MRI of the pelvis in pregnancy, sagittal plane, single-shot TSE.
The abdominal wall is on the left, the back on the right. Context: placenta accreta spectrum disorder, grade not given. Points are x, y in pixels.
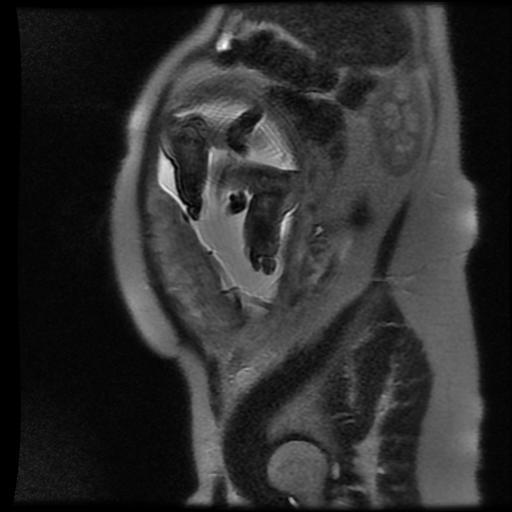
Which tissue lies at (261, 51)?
Maternal bowel.
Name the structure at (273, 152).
Amniotic fluid.
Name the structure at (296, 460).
Femoral head.
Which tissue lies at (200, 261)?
Placenta.
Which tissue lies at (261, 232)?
Fetal limb.